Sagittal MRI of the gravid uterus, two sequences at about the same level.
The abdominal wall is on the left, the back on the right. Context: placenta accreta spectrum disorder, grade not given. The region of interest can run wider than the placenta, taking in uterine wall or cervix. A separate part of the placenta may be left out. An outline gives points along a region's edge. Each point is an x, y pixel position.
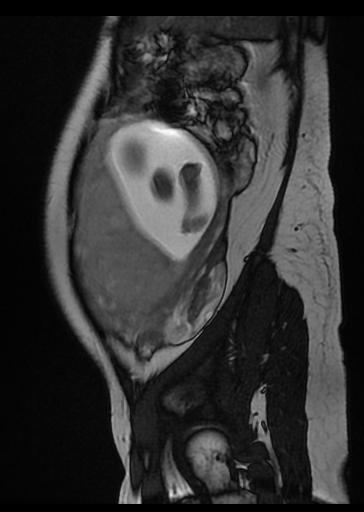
Image 1, balanced SSFP: placenta accreta region of interest, outline 104,118 116,119 103,135 103,152 127,219 143,242 187,269 170,346 155,353 130,352 102,336 78,289 73,195 80,154.
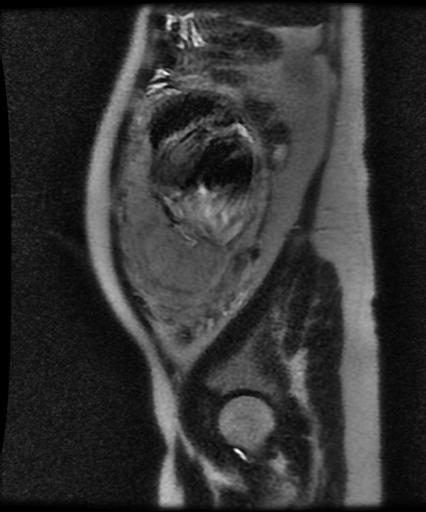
Image 2, single-shot turbo spin echo (ssh-TSE): region of interest, outline 140,121 147,122 151,193 178,228 220,254 257,223 236,289 223,308 201,319 156,315 136,298 122,259 119,179.